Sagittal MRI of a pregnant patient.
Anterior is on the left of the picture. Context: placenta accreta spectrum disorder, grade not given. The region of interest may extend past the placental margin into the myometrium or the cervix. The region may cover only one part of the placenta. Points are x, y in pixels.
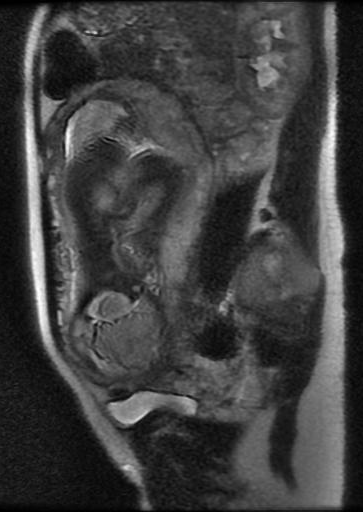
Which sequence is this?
Single-shot TSE.
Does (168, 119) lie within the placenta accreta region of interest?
Yes, it lies within the region.
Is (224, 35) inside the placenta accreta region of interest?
No, it lies outside the region.